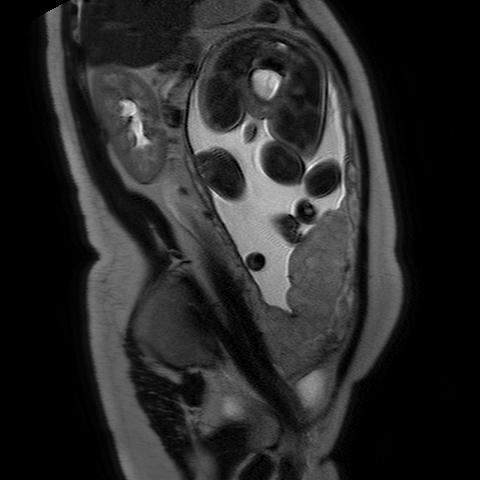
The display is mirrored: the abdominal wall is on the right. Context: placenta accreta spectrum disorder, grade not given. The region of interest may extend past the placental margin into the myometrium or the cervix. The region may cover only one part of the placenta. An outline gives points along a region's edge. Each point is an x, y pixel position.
Sagittal MRI of a pregnant patient, single-shot turbo spin echo.
The placenta accreta region of interest is at most about 40% as thick as it is long. It takes up about 5% of the picture's area.
Position of the placenta accreta region of interest: outline 346,210 325,213 296,249 287,298 293,315 250,302 280,372 309,367 343,344 359,274 359,236.